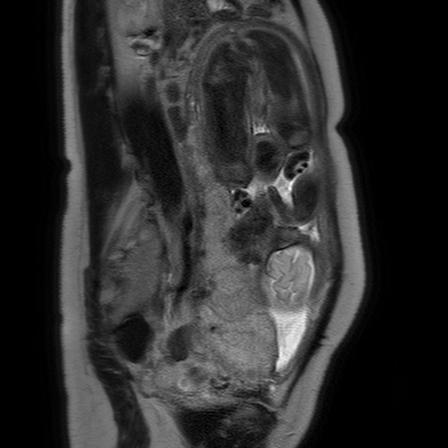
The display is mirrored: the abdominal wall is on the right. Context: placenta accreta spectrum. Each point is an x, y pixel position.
Placental MRI, sagittal, single-shot turbo spin echo.
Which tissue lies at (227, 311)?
Placenta.
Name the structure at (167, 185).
Iliopsoas muscle.
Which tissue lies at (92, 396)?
Subcutaneous fat.
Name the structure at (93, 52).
Paraspinal muscle.
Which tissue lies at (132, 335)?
Rectum or sigmoid colon.